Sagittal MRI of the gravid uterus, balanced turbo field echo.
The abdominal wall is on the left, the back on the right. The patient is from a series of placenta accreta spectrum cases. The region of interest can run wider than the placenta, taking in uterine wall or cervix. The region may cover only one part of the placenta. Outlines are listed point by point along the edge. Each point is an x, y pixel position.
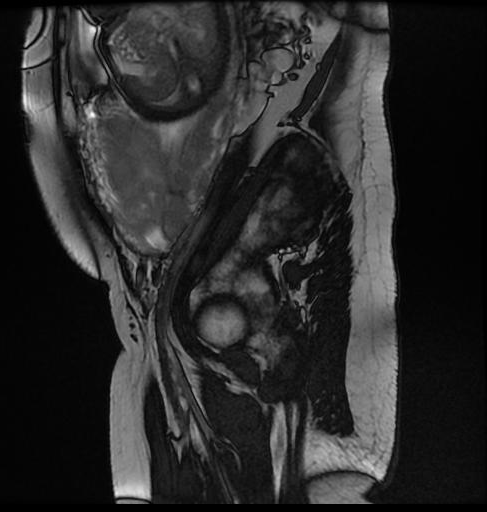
{"region of interest for placenta accreta": "outline 222,93 233,99 229,135 193,215 166,252 131,248 116,233 88,173 82,131 101,113 136,116 171,154"}
From top to bottom the region covers roughly 30% of the picture. At its thickest the region measures about 50% of its long extent.